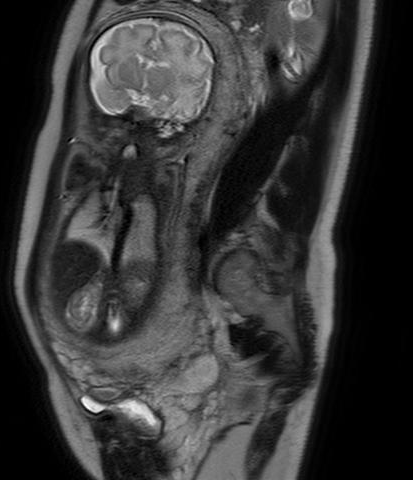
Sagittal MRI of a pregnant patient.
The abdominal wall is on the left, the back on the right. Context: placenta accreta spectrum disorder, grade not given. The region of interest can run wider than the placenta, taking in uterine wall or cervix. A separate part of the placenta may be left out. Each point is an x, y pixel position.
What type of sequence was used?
Single-shot turbo spin echo.
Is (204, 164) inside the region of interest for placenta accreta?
Yes.
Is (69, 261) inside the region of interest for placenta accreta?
No, it lies outside the region.